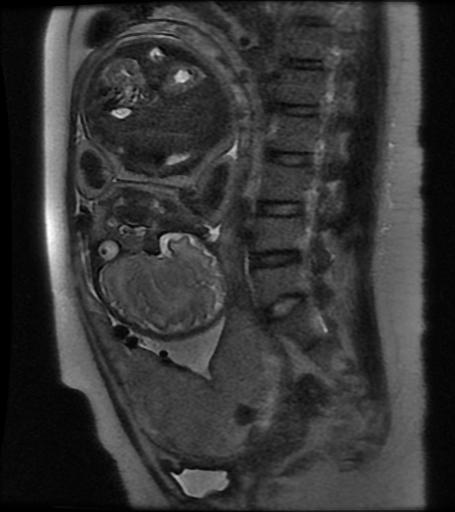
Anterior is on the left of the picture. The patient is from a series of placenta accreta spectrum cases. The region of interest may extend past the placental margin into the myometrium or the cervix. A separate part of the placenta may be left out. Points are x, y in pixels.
Sagittal MRI of the gravid uterus.
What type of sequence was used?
Single-shot TSE.
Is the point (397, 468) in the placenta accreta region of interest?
No.
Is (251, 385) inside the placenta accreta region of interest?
Yes, it lies within the region.
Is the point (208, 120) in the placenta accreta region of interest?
No.